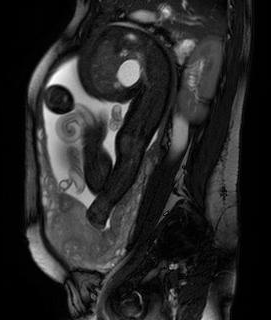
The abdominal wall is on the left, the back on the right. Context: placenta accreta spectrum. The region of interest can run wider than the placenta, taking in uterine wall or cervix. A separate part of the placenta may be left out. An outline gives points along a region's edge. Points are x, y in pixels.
Sagittal MRI of the gravid uterus, balanced SSFP.
{"region of interest for placenta accreta": "outline 138,184 142,184 138,211 130,229 127,249 117,265 102,274 87,268 74,268 65,261 47,238 44,223 44,218 58,195 66,195 79,201 85,208 88,225 101,232 112,227 113,214 119,203"}
The region spans about 30% of the picture's height.